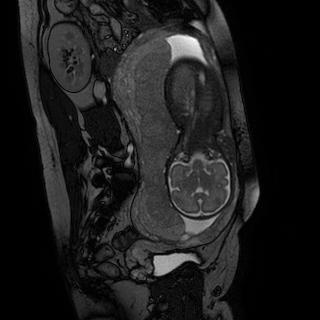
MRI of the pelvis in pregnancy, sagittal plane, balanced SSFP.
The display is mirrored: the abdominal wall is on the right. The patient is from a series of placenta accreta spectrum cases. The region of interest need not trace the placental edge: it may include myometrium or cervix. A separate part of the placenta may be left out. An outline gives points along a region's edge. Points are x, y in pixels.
Placental region of interest: outline 145,30 119,59 112,86 138,157 132,226 145,237 192,245 193,239 168,200 163,184 162,164 176,136 161,92 169,62 168,44.
From top to bottom the region covers roughly 65% of the picture.